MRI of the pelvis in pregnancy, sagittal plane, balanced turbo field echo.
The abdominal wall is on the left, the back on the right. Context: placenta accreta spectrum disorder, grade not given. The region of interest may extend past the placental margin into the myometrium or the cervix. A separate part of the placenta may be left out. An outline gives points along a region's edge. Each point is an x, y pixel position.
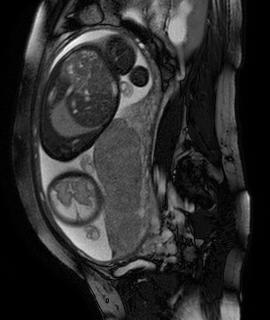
Position of the placenta accreta region of interest: outline 122,119 152,126 151,179 161,232 118,262 114,261 108,235 110,192 94,157 98,139 114,121.
Measurements: The region fills about 8% of the picture.